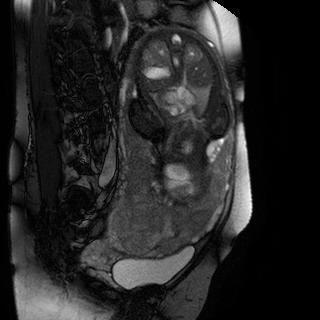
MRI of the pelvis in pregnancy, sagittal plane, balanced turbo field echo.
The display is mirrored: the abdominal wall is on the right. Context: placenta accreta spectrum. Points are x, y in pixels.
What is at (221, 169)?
Placenta.
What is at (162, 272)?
Maternal bladder.
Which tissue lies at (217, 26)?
Subcutaneous fat.
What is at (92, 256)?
Cervix.